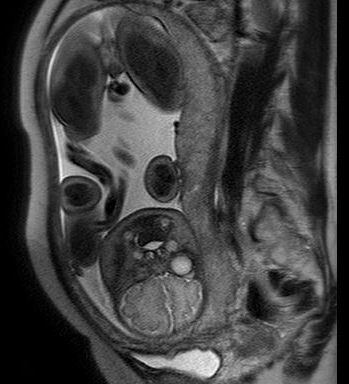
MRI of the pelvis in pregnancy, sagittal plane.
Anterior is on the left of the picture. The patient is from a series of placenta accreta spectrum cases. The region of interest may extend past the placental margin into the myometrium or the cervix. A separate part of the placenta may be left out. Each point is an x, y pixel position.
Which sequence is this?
Single-shot turbo spin echo (ssh-TSE).
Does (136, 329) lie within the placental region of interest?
No, it lies outside the region.
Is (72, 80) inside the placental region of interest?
No, it is outside.
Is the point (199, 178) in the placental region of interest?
Yes, it lies within the region.